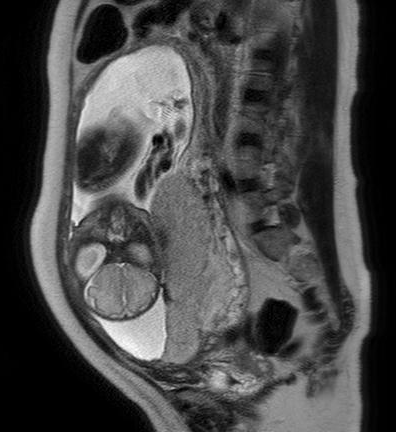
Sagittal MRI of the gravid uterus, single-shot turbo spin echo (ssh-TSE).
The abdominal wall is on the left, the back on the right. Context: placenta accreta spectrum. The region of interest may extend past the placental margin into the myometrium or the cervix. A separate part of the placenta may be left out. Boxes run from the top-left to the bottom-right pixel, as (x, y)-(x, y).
- The region of interest for placenta accreta is at most about 35% as thick as it is long.
- It spans about 50% of the picture's height.
Position of the region of interest for placenta accreta: box (155, 152)-(246, 369).